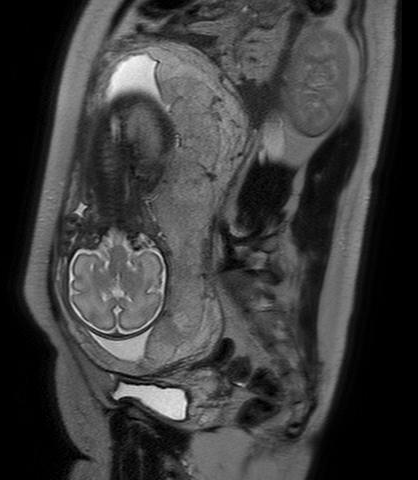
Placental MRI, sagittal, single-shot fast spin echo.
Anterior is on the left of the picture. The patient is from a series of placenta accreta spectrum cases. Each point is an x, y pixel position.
{"amniotic fluid": "(131, 72)", "maternal kidney": "(301, 114)", "placenta": "(226, 139)", "paraspinal muscle": "(328, 170) and (312, 226)", "iliopsoas muscle": "(267, 186)", "rectum or sigmoid colon": "(238, 370) and (262, 407)", "pubic bone": "(148, 439)"}